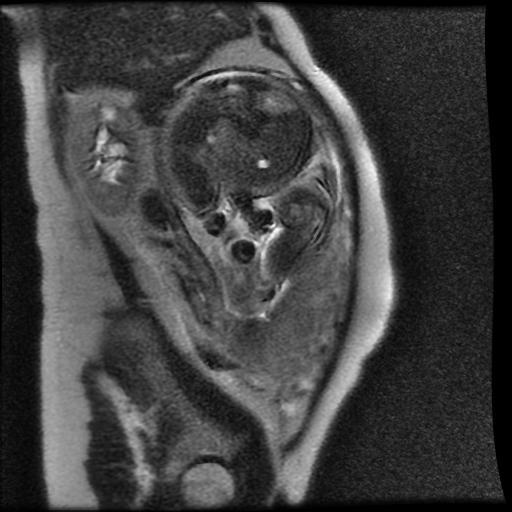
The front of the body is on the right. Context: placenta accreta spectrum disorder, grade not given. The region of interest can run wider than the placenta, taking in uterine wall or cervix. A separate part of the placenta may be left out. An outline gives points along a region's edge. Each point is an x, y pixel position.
MRI of the pelvis in pregnancy, sagittal plane, single-shot turbo spin echo (ssh-TSE).
Measurements: The placental region of interest takes up about 4% of the picture's area.
Placental region of interest: outline (333, 225) (320, 249) (293, 267) (296, 283) (273, 314) (243, 318) (221, 310) (217, 318) (215, 329) (228, 352) (262, 387) (295, 394) (332, 355) (349, 291) (349, 263).